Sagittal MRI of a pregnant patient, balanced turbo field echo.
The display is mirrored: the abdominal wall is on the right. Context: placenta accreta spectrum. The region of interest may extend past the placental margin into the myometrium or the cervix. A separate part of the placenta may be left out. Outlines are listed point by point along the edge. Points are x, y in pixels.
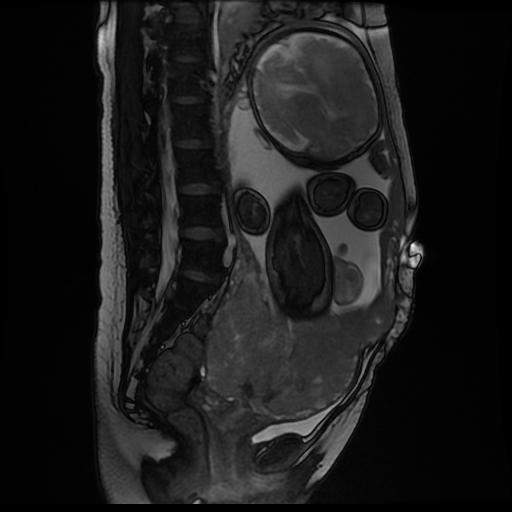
Position of the placental region of interest: outline 387,232 374,304 295,324 278,320 265,303 258,261 241,238 225,302 206,337 206,377 194,393 216,438 245,438 268,424 309,417 344,395 362,355 392,318 395,249.
The region spans about 40% of the picture's height.